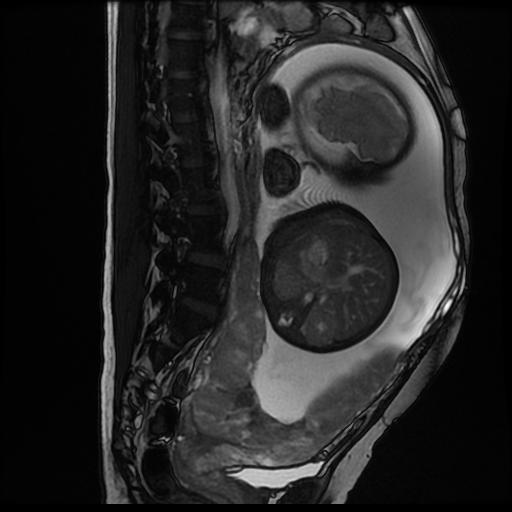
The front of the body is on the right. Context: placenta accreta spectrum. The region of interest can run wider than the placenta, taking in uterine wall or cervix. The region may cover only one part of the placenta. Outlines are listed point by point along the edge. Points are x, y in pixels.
Placental MRI, sagittal, balanced SSFP.
Region of interest for placenta accreta: outline (238, 236) (224, 312) (200, 350) (182, 405) (175, 457) (189, 472) (222, 466) (302, 467) (400, 375) (393, 347) (343, 380) (290, 426) (258, 412) (249, 377) (267, 335) (267, 318) (256, 290) (254, 246).
From top to bottom the region covers roughly 45% of the picture. It takes up about 7% of the picture's area.